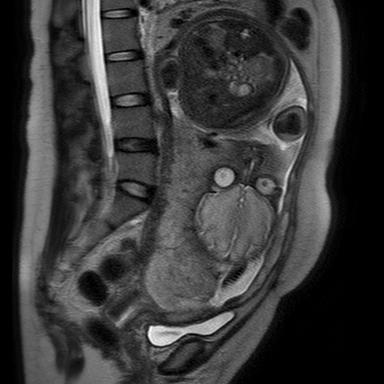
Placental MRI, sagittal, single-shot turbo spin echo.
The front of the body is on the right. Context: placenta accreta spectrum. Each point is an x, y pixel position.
{"fetal trunk": "(227, 117)", "placenta": "(180, 177)", "fetal brain": "(215, 224)", "subcutaneous fat": "(309, 227)", "rectum or sigmoid colon": "(101, 335)"}